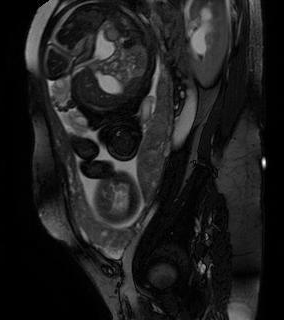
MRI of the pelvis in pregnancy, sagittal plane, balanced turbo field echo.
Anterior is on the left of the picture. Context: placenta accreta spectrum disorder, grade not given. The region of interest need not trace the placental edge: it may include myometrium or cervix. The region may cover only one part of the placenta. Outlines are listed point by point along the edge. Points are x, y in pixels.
Position of the region of interest for placenta accreta: outline (163, 64) (170, 78) (172, 96) (170, 153) (165, 159) (153, 200) (122, 253) (118, 258) (106, 257) (84, 240) (78, 229) (70, 200) (70, 174) (74, 166) (83, 196) (96, 222) (106, 228) (121, 231) (136, 221) (144, 211) (146, 201) (138, 179) (137, 158) (155, 110) (158, 79).
- From top to bottom the region covers roughly 60% of the picture.
- It fills about 5% of the picture.